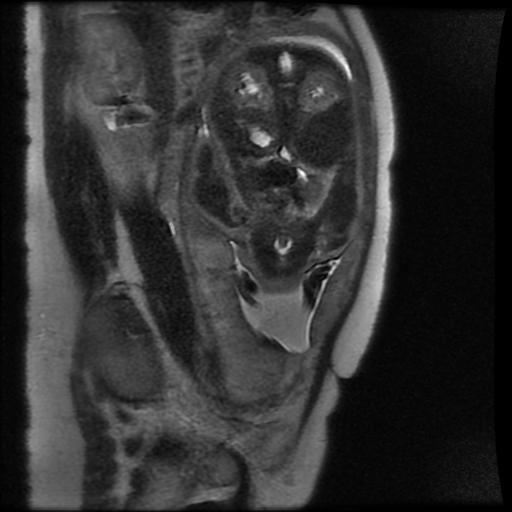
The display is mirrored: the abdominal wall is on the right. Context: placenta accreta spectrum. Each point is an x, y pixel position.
Sagittal MRI of a pregnant patient, single-shot turbo spin echo.
Position of the paraspinal muscle: (73, 163) and (84, 224).
Position of the placenta: (206, 252).
Position of the iliopsoas muscle: (161, 263).
Position of the subcutaneous fat: (58, 325).
Position of the gluteal muscle: (94, 426).